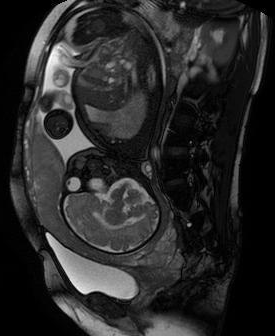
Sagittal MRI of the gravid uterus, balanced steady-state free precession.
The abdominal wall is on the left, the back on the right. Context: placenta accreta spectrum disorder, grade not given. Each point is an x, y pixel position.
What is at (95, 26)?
Fetal limb.
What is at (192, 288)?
Rectum or sigmoid colon.
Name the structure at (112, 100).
Fetal trunk.
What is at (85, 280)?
Maternal bladder.
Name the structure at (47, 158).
Placenta.